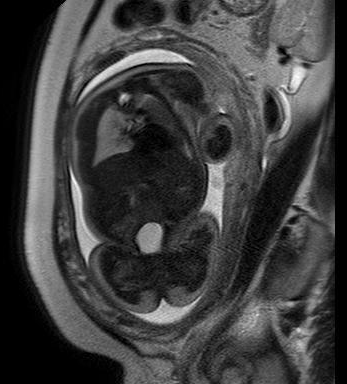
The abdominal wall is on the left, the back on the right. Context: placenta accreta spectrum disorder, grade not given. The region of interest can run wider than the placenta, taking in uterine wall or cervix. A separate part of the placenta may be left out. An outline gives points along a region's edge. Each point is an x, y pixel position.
Placental MRI, sagittal, single-shot fast spin echo.
Position of the placental region of interest: outline 184,38 214,49 238,71 253,96 261,131 253,204 236,264 224,294 188,317 209,290 221,249 226,165 238,151 241,126 221,107 201,67 161,45.
The region is at most about 10% as thick as it is long.